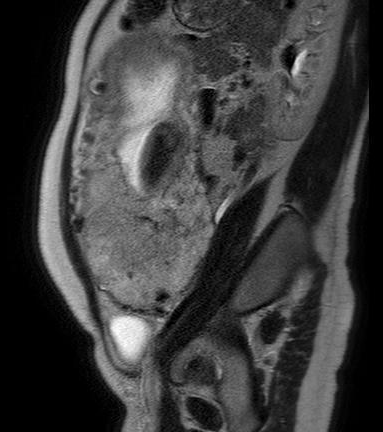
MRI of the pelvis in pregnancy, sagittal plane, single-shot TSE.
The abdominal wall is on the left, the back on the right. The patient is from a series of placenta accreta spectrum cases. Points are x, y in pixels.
Position of the maternal bowel: (258, 51), (211, 55) and (222, 165).
Position of the amniotic fluid: (150, 99).
Position of the placenta: (102, 216) and (127, 252).
Position of the iliopsoas muscle: (193, 317).
Position of the subcutaneous fat: (321, 360).
Position of the gluteal muscle: (286, 385).